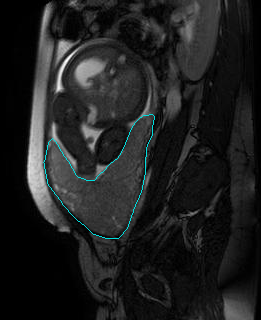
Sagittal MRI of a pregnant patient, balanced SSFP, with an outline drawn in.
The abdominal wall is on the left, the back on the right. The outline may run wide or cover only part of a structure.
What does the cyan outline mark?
The placenta accreta region of interest. It fills about 7% of the picture.